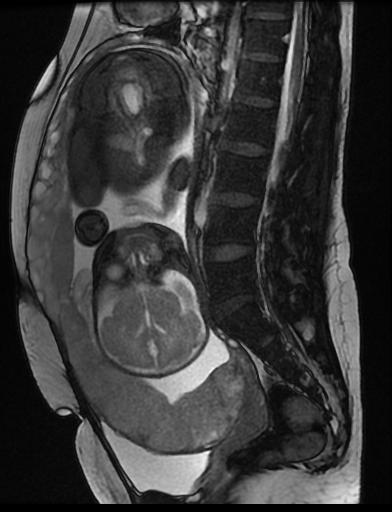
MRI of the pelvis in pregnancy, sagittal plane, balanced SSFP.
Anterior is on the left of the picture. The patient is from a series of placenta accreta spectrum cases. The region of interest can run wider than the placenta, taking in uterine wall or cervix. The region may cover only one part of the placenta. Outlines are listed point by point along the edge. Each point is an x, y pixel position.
Position of the placenta accreta region of interest: outline 66,203 72,233 67,294 104,359 161,392 172,405 225,365 231,338 254,364 266,411 264,429 222,454 219,442 191,452 161,452 127,439 88,404 61,339 30,285 27,267 28,245 35,229.
The region spans about 50% of the picture's height.